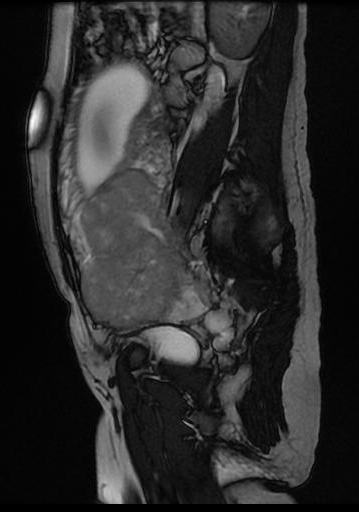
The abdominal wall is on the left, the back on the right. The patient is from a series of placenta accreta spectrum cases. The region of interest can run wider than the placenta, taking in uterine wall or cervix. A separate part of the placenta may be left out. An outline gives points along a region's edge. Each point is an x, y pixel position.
MRI of the pelvis in pregnancy, sagittal plane, two sequences at about the same level.
Image 1, balanced turbo field echo: placenta accreta region of interest, outline 124,166 152,181 206,273 206,302 198,315 168,326 120,333 100,327 86,312 65,201.
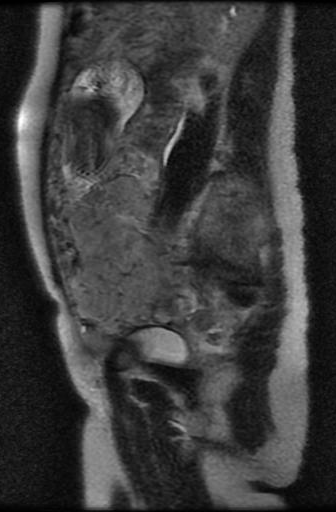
Image 2, single-shot fast spin echo: region of interest, outline 113,177 143,191 156,241 187,268 195,294 192,327 142,323 110,335 79,317 42,215 72,206.